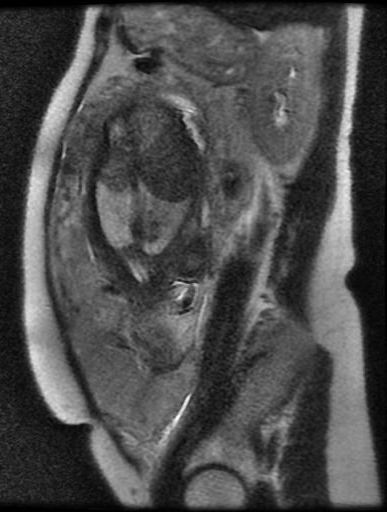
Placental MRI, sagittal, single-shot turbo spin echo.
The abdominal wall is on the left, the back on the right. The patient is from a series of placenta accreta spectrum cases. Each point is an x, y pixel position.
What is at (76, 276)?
Placenta.
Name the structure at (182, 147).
Fetal trunk.
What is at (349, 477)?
Subcutaneous fat.
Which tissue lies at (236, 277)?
Iliopsoas muscle.
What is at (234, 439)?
Hip bone.